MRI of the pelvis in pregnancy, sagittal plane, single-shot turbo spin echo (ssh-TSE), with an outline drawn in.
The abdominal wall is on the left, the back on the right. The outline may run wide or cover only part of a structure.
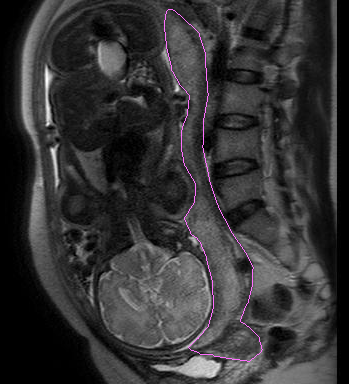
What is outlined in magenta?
The placenta accreta region of interest. It is at most about 10% as thick as it is long.